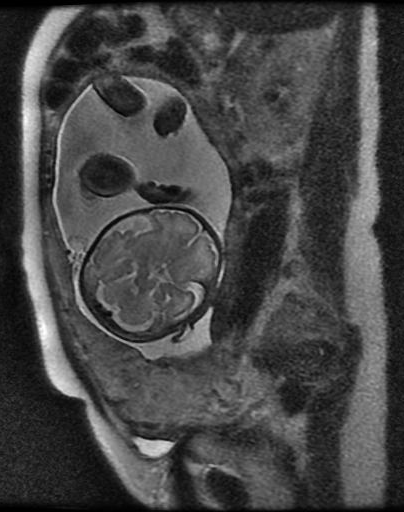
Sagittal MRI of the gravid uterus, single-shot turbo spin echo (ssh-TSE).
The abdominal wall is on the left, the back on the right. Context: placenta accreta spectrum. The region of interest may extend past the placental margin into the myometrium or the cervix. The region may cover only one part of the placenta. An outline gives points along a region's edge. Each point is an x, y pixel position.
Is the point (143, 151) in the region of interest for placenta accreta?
No, it is outside.
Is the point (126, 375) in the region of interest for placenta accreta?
Yes.
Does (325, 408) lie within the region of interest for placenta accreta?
No, it lies outside the region.
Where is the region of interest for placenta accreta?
Region of interest for placenta accreta: outline (239, 204) (242, 228) (231, 340) (244, 407) (228, 428) (143, 437) (118, 415) (102, 381) (71, 336) (54, 271) (54, 234) (81, 322) (153, 359) (203, 355) (216, 345) (211, 334) (215, 301) (227, 278) (228, 225).